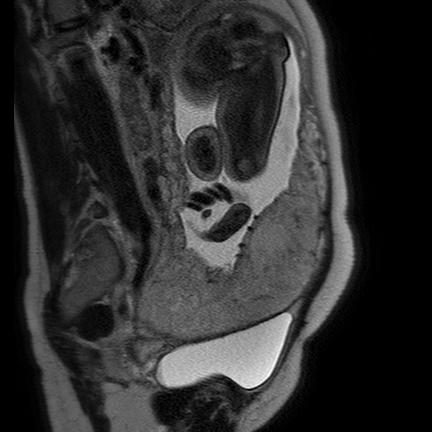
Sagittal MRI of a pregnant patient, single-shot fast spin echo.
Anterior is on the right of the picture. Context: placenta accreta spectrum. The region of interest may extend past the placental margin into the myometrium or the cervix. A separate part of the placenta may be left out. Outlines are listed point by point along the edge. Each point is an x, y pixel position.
Placental region of interest: outline 306,150 292,192 255,222 227,276 214,279 203,260 188,254 178,214 169,210 134,312 182,340 247,327 291,304 324,254 329,209 323,173.
- The region fills about 9% of the picture.